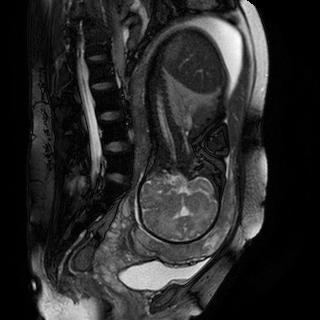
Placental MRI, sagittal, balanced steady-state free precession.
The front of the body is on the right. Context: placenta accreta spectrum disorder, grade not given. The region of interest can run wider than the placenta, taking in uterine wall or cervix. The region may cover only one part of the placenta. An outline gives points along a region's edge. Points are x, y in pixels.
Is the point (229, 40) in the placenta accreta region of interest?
No, it is outside.
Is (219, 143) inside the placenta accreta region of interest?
No, it lies outside the region.
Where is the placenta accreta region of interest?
Placenta accreta region of interest: outline 159,36 146,48 132,73 129,85 130,107 135,127 133,184 116,212 100,247 99,259 107,267 123,267 156,257 170,263 187,263 205,259 219,246 233,221 234,200 230,176 224,205 216,227 202,239 189,245 170,246 155,241 138,227 134,211 135,187 150,154 146,130 143,76 149,56.